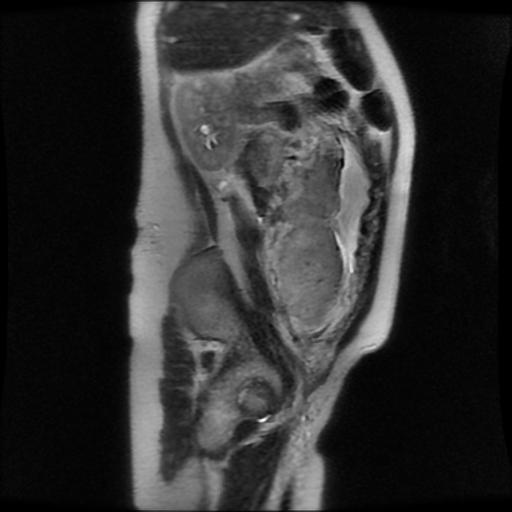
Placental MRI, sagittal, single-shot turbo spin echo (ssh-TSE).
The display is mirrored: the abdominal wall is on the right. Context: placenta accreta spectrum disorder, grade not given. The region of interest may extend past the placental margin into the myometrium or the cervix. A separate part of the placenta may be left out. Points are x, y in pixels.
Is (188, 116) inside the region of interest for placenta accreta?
No.
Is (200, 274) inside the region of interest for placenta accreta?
No, it lies outside the region.
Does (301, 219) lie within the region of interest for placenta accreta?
Yes, it lies within the region.